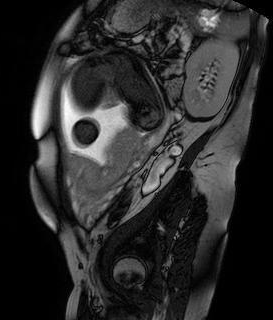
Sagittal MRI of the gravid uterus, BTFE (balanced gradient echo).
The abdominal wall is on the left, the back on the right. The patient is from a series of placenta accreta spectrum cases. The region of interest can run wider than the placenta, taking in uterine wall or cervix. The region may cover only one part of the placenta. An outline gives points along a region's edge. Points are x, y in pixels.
Position of the region of interest for placenta accreta: outline 127,128 135,129 149,141 151,152 86,228 71,205 64,162 71,151 104,170 114,143.
- From top to bottom the region covers roughly 30% of the picture.